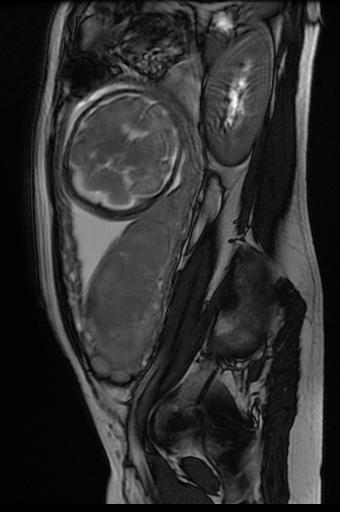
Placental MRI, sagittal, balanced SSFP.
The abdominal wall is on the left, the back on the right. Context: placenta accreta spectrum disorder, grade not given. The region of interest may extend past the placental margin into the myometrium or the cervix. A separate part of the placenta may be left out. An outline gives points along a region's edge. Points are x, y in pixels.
Measurements: The placental region of interest takes up about 7% of the picture's area. It spans about 40% of the picture's height.
Position of the placental region of interest: outline 185,184 198,186 193,216 153,349 129,383 109,381 92,369 81,342 90,287 130,224.